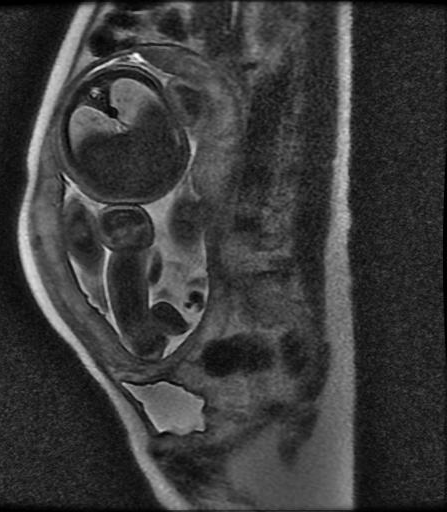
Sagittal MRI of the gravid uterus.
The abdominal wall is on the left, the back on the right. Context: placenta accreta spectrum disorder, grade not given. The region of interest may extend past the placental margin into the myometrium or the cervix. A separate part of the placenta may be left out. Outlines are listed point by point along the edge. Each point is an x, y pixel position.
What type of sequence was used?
Single-shot turbo spin echo (ssh-TSE).
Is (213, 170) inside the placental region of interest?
Yes, it lies within the region.
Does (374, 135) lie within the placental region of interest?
No, it lies outside the region.
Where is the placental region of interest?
Placental region of interest: outline 160,45 201,55 226,77 238,105 239,128 237,162 217,245 227,284 228,321 199,358 151,374 113,364 74,328 43,266 36,211 39,151 44,142 57,176 60,236 68,266 79,291 121,345 142,360 168,357 200,325 209,291 207,232 212,209 192,173 212,122 212,106 203,85 147,58 143,49.